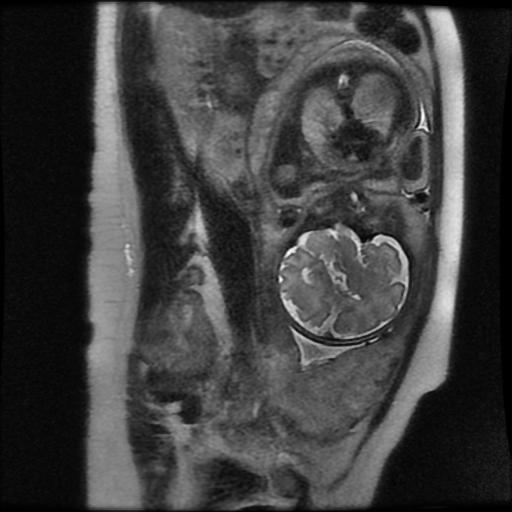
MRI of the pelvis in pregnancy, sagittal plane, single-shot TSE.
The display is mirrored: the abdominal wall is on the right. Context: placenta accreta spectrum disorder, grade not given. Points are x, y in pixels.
Paraspinal muscle: (137, 56) and (162, 220).
Fetal trunk: (353, 138).
Iliopsoas muscle: (229, 225).
Myometrium: (273, 330).
Placenta: (320, 410).
Subcutaneous fat: (110, 427) and (115, 475).